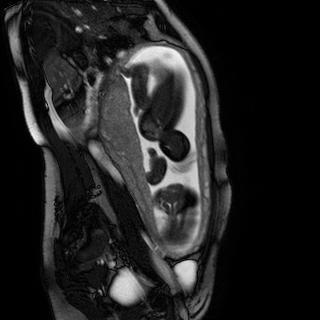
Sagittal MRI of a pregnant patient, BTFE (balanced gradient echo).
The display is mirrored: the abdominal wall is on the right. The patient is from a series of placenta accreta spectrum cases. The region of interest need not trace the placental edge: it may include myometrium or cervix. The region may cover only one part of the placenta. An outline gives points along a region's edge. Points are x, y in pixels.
Position of the placenta accreta region of interest: outline 115,70 104,72 99,88 100,135 158,247 161,239 155,228 136,133 127,112 129,98 121,75.
Measurements: The region takes up about 4% of the picture's area. It spans about 55% of the picture's height.